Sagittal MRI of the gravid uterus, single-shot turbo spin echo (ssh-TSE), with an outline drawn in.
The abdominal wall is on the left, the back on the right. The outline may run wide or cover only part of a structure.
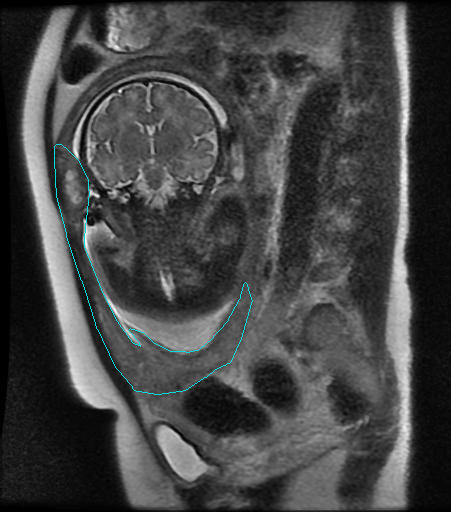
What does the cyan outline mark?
The placental region of interest. It takes up about 4% of the picture's area.